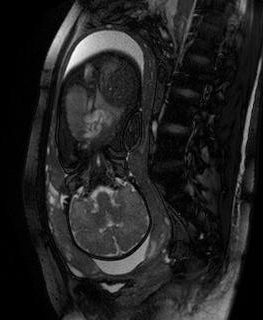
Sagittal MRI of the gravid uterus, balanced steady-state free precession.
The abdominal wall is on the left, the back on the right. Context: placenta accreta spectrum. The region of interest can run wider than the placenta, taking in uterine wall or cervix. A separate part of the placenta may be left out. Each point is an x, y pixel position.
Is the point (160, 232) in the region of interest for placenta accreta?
Yes.
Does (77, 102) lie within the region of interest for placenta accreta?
No, it lies outside the region.